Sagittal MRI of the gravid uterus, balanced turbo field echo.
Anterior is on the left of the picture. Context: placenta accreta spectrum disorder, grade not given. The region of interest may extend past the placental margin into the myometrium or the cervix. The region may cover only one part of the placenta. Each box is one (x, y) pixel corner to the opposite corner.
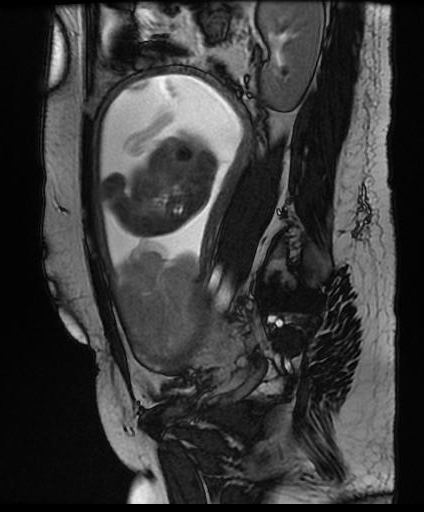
At its thickest the placenta accreta region of interest measures about 70% of its long extent. It takes up about 4% of the picture's area.
Placenta accreta region of interest: box (109, 253) to (214, 374).